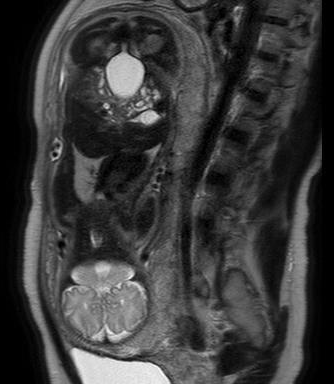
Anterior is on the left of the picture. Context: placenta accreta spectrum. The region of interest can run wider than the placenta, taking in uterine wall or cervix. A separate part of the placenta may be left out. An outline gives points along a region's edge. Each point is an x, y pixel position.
Sagittal MRI of the gravid uterus, single-shot TSE.
At its thickest the placental region of interest measures about 10% of its long extent.
Position of the placental region of interest: outline (161, 7) (191, 21) (204, 47) (208, 72) (205, 116) (178, 196) (176, 325) (160, 353) (112, 359) (112, 350) (136, 340) (150, 319) (150, 260) (159, 240) (163, 220) (161, 191) (179, 125) (179, 96) (185, 75) (187, 46) (178, 30) (162, 15).